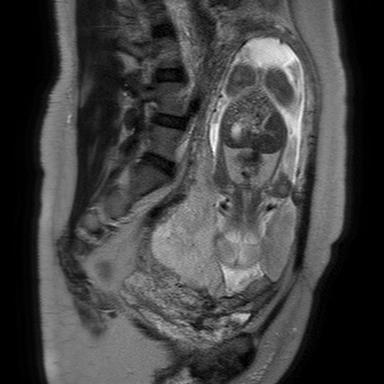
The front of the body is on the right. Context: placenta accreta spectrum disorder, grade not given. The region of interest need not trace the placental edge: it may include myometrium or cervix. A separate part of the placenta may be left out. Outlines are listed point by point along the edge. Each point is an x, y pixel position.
Sagittal MRI of the gravid uterus, single-shot TSE.
Region of interest for placenta accreta: outline (203, 116) (185, 176) (174, 199) (140, 239) (136, 268) (128, 278) (128, 287) (141, 302) (160, 318) (180, 322) (196, 323) (199, 317) (263, 305) (283, 278) (298, 226) (291, 201) (276, 209) (266, 220) (262, 238) (261, 265) (266, 274) (240, 293) (225, 294) (212, 243) (218, 190) (210, 170) (209, 124).
- The region takes up about 10% of the picture's area.
- It spans about 55% of the picture's height.